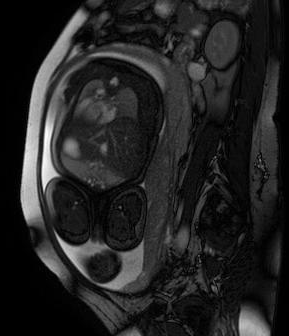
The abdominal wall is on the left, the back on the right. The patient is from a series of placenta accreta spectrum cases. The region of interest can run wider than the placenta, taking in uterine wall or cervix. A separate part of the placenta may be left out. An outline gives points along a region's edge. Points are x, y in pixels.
MRI of the pelvis in pregnancy, sagittal plane, balanced SSFP.
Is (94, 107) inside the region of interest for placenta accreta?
No, it is outside.
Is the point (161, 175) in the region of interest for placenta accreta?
Yes.
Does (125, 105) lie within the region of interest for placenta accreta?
No, it lies outside the region.
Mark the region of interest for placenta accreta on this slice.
Region of interest for placenta accreta: outline 167,126 173,143 176,169 158,269 149,285 136,293 118,291 135,282 143,270 149,219 146,190 148,170.